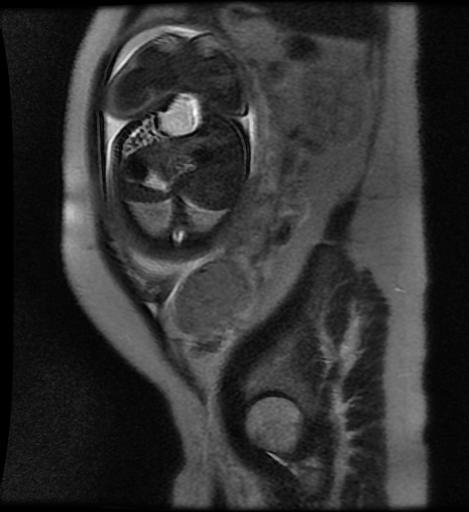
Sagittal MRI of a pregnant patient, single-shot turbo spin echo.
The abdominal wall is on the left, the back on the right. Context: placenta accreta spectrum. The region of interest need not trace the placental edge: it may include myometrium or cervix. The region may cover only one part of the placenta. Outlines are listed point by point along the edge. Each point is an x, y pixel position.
The placental region of interest takes up about 3% of the picture's area.
Position of the placental region of interest: outline 257,177 266,184 274,227 254,287 225,321 185,330 177,299 192,278 229,252 240,204.